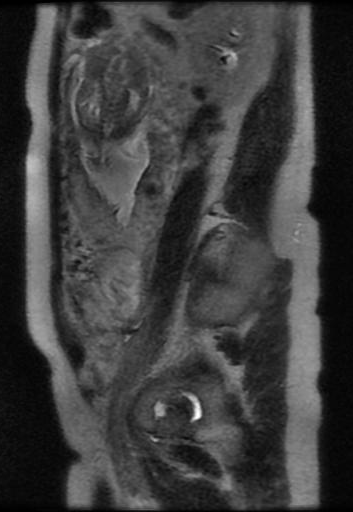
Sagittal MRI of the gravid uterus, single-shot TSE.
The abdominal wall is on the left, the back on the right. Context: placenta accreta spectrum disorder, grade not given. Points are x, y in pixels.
Maternal bowel: (148, 50).
Iliopsoas muscle: (188, 198) and (144, 353).
Hip bone: (202, 274).
Femoral head: (212, 397).
Subcutaneous fat: (96, 461).
Gluteal muscle: (259, 466).